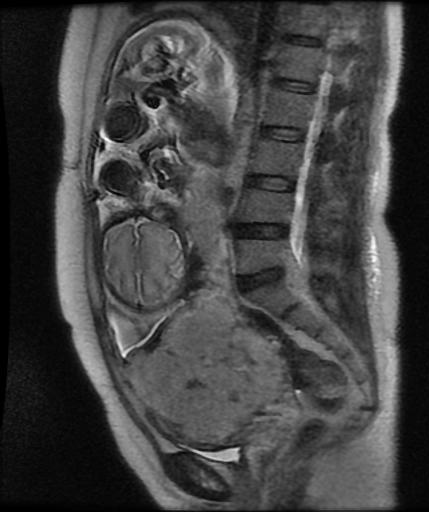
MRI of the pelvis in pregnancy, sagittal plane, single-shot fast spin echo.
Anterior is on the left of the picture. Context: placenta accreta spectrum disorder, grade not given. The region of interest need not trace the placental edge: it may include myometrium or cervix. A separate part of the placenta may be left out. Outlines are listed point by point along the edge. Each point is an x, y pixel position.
The placental region of interest spans about 55% of the picture's height.
{"placental region of interest": "outline 208,168 220,170 220,223 231,253 231,282 243,312 283,363 297,417 261,444 200,450 155,428 124,366 199,285 203,271 189,235 189,202 196,176"}